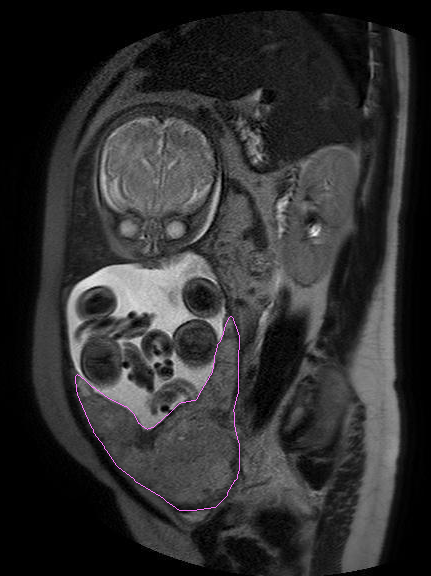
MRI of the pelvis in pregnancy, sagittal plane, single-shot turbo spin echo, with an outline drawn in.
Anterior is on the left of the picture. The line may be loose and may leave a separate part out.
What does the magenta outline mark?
The placental region of interest. It spans about 35% of the picture's height. It takes up about 5% of the picture's area.